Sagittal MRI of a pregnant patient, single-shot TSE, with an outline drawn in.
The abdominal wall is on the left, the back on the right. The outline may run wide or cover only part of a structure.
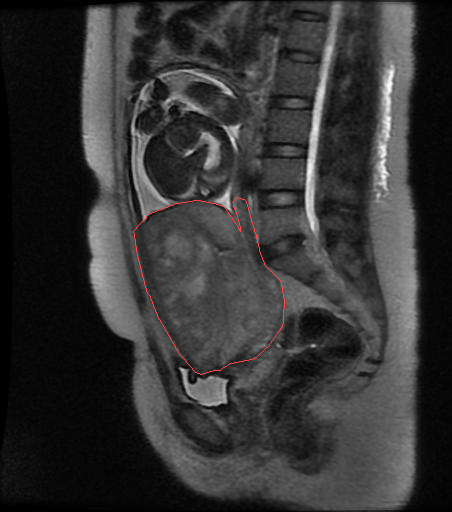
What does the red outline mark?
The region of interest for placenta accreta. At its thickest the region measures about 65% of its long extent. It fills about 8% of the picture.